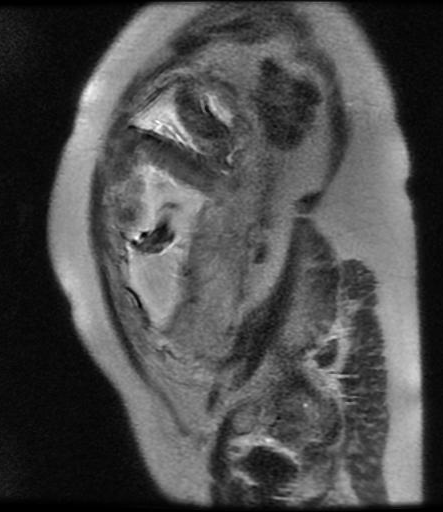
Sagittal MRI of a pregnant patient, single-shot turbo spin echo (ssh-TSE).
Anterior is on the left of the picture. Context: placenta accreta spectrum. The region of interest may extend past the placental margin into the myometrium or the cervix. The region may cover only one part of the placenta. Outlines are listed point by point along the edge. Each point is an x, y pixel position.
Position of the placenta accreta region of interest: outline 242,93 262,131 268,190 233,334 224,357 211,360 189,354 167,330 189,303 200,217 230,202 238,153 231,118.
The region takes up about 5% of the picture's area. At its thickest the region measures about 20% of its long extent.